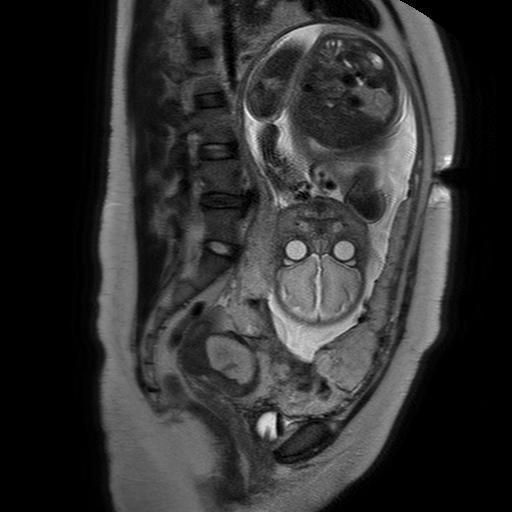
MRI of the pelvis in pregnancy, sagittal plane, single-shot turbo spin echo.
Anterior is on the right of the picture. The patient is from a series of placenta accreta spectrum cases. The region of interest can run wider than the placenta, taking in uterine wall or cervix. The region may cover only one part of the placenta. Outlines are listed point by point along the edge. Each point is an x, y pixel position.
Placenta accreta region of interest: outline 255,171 250,225 235,264 187,334 180,358 184,374 247,411 275,413 277,423 331,417 354,397 391,338 416,201 412,195 398,216 391,264 367,317 325,350 307,355 278,331 274,229.
Measurements: From top to bottom the region covers roughly 50% of the picture.